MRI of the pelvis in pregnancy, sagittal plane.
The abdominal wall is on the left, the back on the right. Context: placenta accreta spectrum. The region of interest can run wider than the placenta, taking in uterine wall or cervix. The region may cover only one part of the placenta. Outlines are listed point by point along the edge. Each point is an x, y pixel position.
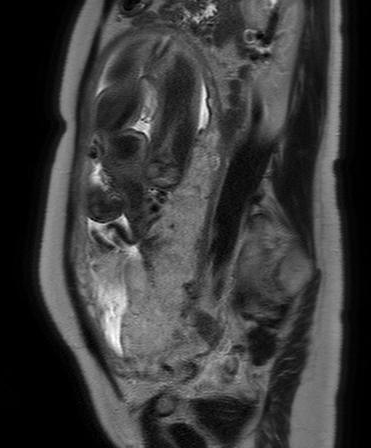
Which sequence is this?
Single-shot TSE.
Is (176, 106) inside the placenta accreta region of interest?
No, it lies outside the region.
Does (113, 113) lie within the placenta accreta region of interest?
No, it is outside.
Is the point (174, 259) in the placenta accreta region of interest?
Yes, it is inside.
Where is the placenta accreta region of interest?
Placenta accreta region of interest: outline (203, 130) (219, 131) (222, 161) (206, 213) (199, 281) (175, 356) (153, 367) (135, 366) (123, 344) (129, 307) (126, 267) (132, 259) (152, 277) (147, 239) (190, 169).